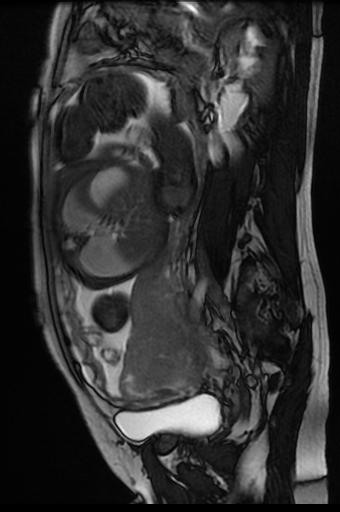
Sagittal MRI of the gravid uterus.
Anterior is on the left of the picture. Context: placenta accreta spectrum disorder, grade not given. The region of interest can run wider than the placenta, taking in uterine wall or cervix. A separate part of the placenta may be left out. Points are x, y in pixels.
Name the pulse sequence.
Balanced steady-state free precession.
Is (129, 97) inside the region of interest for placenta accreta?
No, it is outside.
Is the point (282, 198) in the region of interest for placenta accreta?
No, it is outside.
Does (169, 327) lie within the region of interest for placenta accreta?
Yes, it lies within the region.